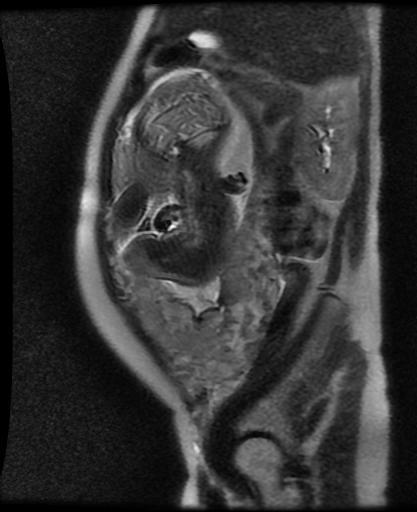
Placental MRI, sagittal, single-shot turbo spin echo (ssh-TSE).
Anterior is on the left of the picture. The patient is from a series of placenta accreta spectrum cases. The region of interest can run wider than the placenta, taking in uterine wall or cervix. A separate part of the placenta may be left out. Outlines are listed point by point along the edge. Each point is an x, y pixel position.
The placenta accreta region of interest spans about 40% of the picture's height. It takes up about 6% of the picture's area.
{"placenta accreta region of interest": "outline 261,170 276,297 245,362 223,387 187,383 119,284 112,247 163,295 187,301 200,321 210,313 224,312 228,302 224,280 249,221"}